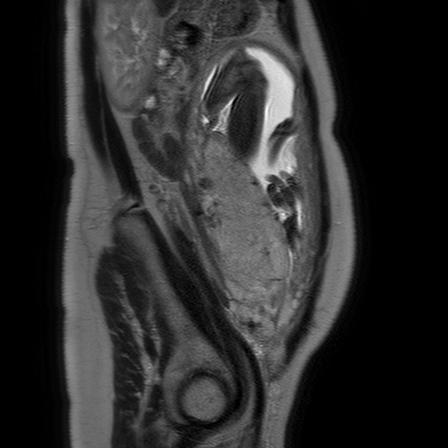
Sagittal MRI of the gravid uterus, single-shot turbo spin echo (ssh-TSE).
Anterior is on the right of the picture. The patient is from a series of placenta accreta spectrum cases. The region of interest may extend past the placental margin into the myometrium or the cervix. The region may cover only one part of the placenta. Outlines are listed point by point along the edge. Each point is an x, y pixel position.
Measurements: From top to bottom the region of interest for placenta accreta covers roughly 50% of the picture.
Region of interest for placenta accreta: outline 216,131 191,144 188,201 222,300 241,333 272,344 287,334 295,317 282,287 282,240 251,174 224,150.